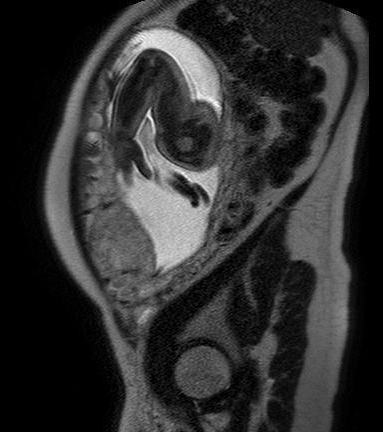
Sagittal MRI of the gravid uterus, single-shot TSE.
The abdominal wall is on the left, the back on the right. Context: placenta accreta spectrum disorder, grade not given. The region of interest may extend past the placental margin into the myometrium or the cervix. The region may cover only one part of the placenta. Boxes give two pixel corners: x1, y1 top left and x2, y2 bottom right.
Position of the placental region of interest: box x1=83 y1=198 x2=155 y2=300.
- The region is at most about 60% as thick as it is long.
- From top to bottom the region covers roughly 25% of the picture.